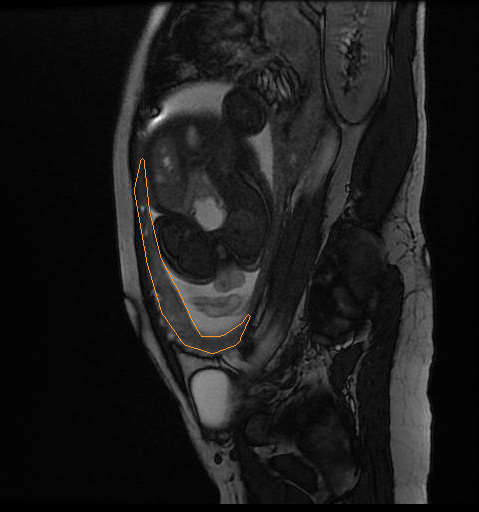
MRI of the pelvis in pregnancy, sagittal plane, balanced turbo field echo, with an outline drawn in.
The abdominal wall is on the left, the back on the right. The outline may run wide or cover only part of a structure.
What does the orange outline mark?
The placental region of interest. It spans about 35% of the picture's height.